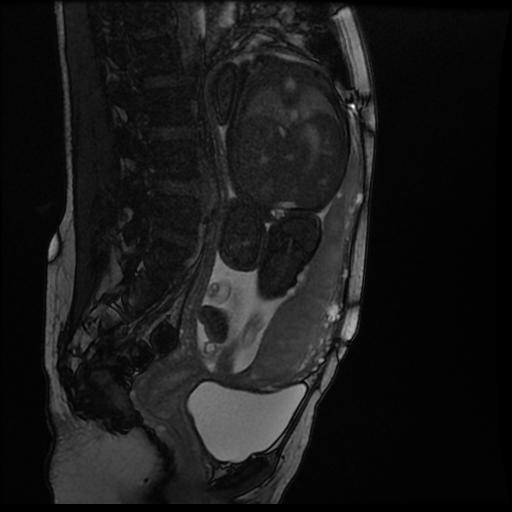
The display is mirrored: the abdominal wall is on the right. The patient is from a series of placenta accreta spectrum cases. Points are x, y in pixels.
Placental MRI, sagittal, balanced steady-state free precession.
{"maternal bowel": "(324, 46)", "maternal vertebral body": "(146, 152) and (157, 206)", "amniotic fluid": "(248, 303)", "placenta": "(286, 322)", "cervix": "(155, 397)", "rectum or sigmoid colon": "(88, 398)", "subcutaneous fat": "(122, 462)"}